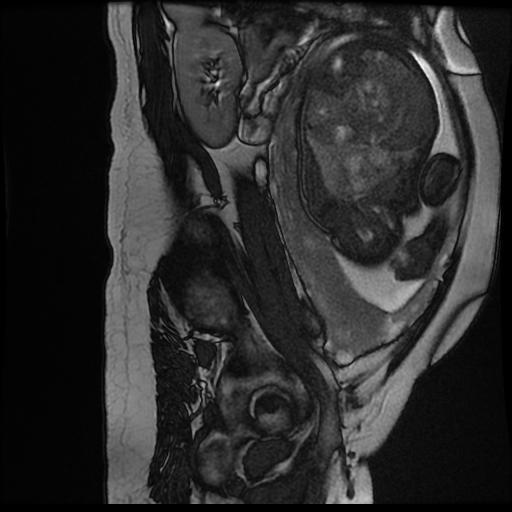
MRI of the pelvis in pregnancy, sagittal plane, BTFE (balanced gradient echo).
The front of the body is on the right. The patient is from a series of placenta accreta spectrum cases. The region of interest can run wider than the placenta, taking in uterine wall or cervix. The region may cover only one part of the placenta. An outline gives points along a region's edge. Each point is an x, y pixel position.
{"placenta accreta region of interest": "outline 289,94 270,145 278,213 297,272 322,316 326,347 336,360 347,361 397,339 428,307 443,274 452,231 426,287 408,304 388,311 369,304 339,268 327,240 299,206 291,156"}
The region takes up about 4% of the picture's area. It spans about 50% of the picture's height.